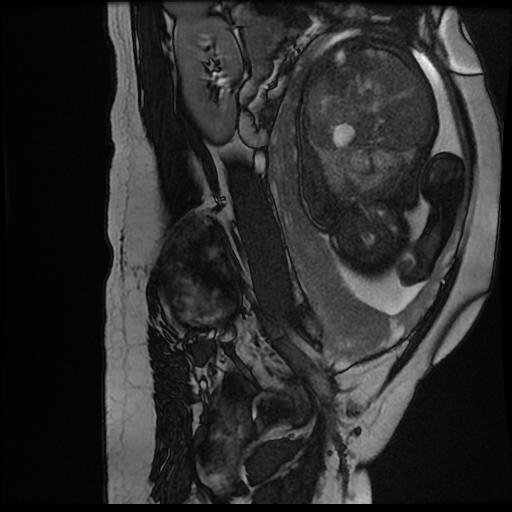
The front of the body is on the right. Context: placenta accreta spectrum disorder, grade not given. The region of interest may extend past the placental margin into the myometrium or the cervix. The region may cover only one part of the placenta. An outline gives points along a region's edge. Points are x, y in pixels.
Sagittal MRI of the gravid uterus, BTFE (balanced gradient echo).
- From top to bottom the placental region of interest covers roughly 55% of the picture.
- It fills about 5% of the picture.
Position of the placental region of interest: outline (287, 93) (273, 127) (266, 168) (273, 200) (292, 265) (321, 327) (326, 349) (337, 362) (359, 363) (398, 343) (430, 304) (454, 256) (456, 228) (429, 281) (394, 317) (358, 298) (297, 200).